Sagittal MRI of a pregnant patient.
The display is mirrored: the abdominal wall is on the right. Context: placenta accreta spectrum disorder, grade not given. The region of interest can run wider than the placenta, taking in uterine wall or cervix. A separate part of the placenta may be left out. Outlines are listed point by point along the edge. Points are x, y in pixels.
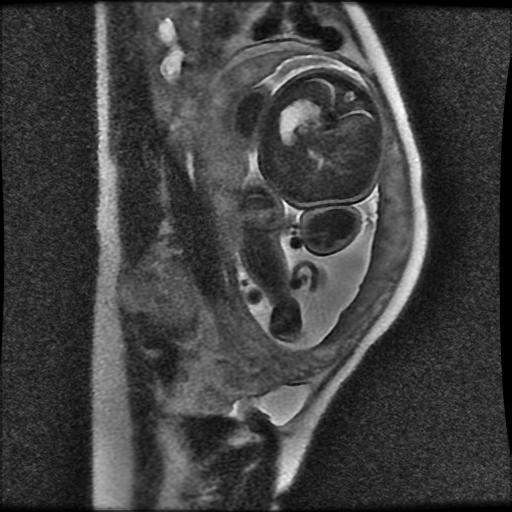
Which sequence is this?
Single-shot turbo spin echo.
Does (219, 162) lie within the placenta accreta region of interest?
Yes.
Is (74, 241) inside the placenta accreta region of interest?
No, it is outside.
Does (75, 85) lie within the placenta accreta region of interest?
No, it is outside.
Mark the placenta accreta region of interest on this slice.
Placenta accreta region of interest: outline 294,38 237,54 209,78 193,115 200,195 224,277 229,324 242,355 266,381 295,380 340,357 390,292 407,241 404,163 391,136 389,158 381,175 374,255 363,283 327,340 299,353 283,349 259,326 239,295 228,225 233,189 245,159 222,127 224,115 243,89 260,81 291,53.